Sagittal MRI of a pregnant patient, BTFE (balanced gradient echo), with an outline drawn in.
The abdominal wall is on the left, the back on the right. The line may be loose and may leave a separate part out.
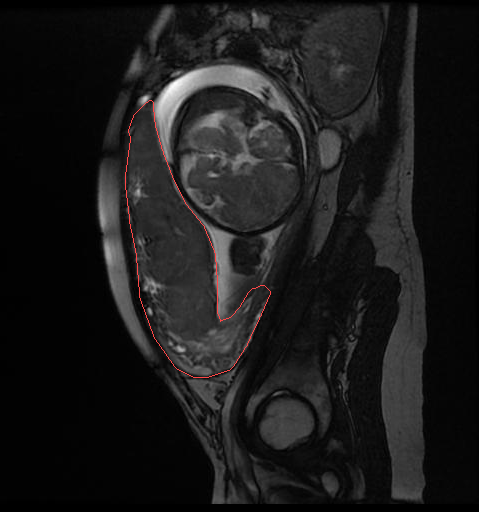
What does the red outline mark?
The region of interest for placenta accreta. From top to bottom the region covers roughly 55% of the picture.